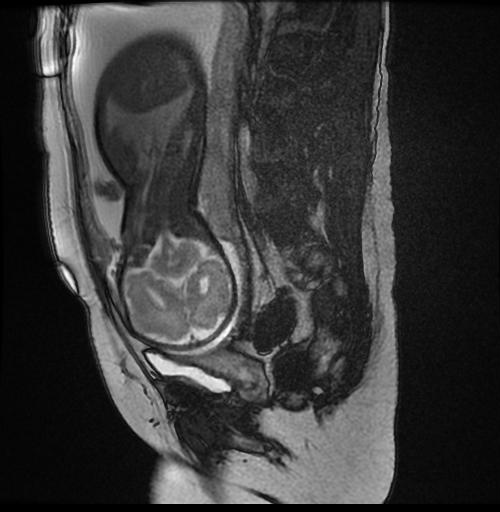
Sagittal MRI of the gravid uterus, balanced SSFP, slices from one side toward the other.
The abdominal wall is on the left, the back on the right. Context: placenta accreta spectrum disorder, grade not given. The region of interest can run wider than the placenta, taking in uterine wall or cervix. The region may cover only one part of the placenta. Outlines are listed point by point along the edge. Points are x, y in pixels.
Image 1: region of interest for placenta accreta, outline 237,8 245,21 235,87 234,212 248,258 234,240 209,228 201,180 208,163 208,116 214,64 227,14.
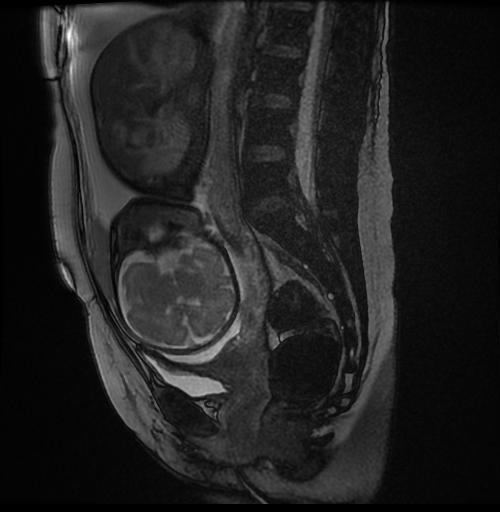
Image 2: region of interest, outline 246,12 235,79 235,185 246,224 268,274 262,331 267,341 265,384 261,395 238,389 198,370 209,363 230,338 241,334 241,311 246,298 235,254 208,202 211,105 218,46 227,21.
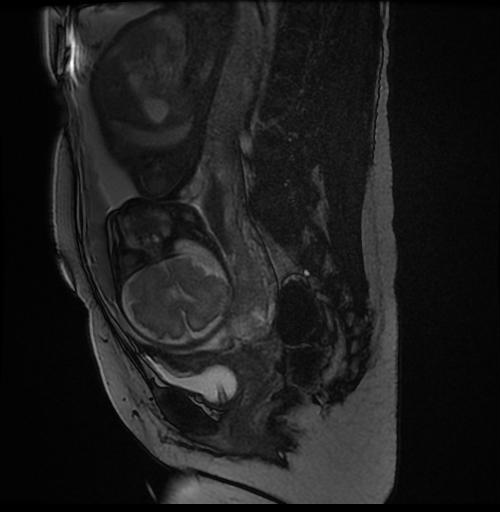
Image 3: region of interest, outline 246,12 257,13 264,27 253,98 237,136 247,215 267,251 276,291 270,330 278,374 264,392 243,386 237,371 220,363 238,275 203,204 211,181 210,124.
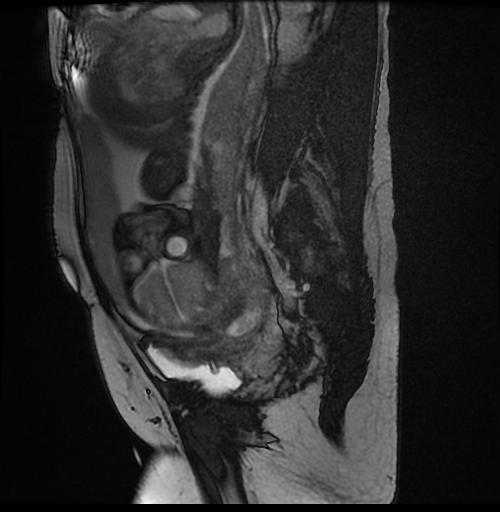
Image 4: region of interest, outline 256,2 266,13 272,48 245,156 245,213 278,293 283,357 267,376 254,379 220,360 212,337 220,305 220,221 208,108.
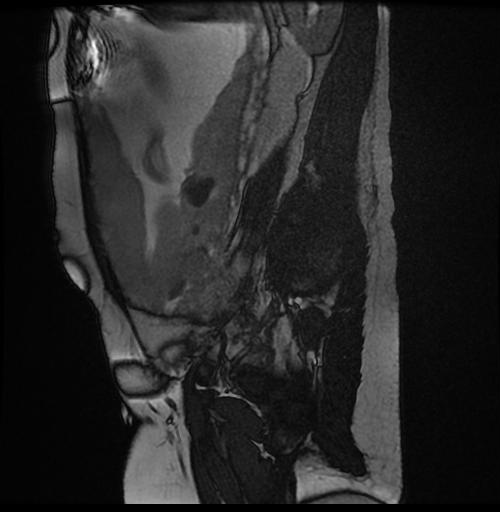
Image 5: region of interest, outline 265,24 270,56 229,247 240,273 230,305 196,322 130,305 95,205 85,116 90,107 103,115 137,180 141,261 150,262 161,202 183,195 204,116.
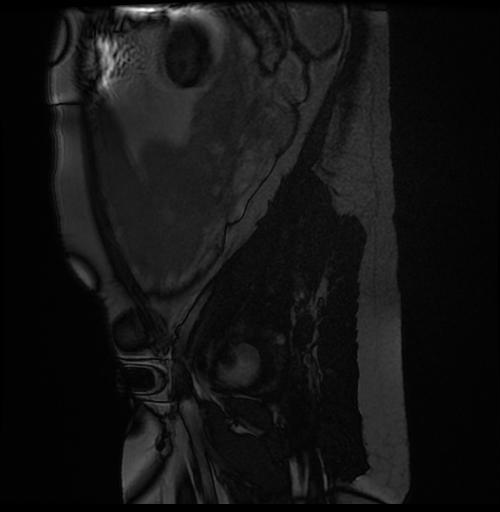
Image 6: region of interest, outline 236,31 254,40 254,90 219,254 177,291 147,292 122,256 104,206 92,120 101,105 110,113 135,176 146,181 144,148 153,140 187,143 198,104.
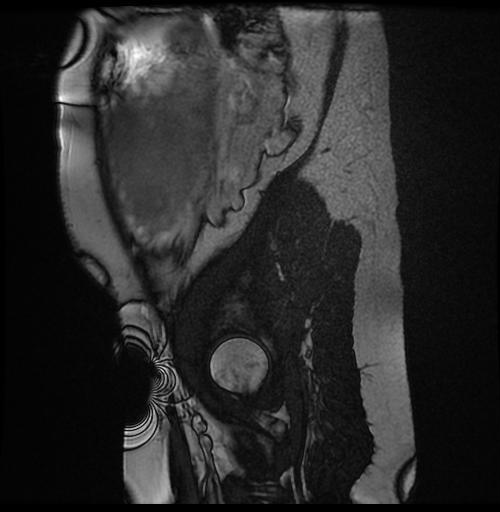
Image 7: region of interest, outline 214,57 210,128 219,128 219,135 203,216 190,246 155,249 141,243 120,205 108,113 115,102 156,99 182,72.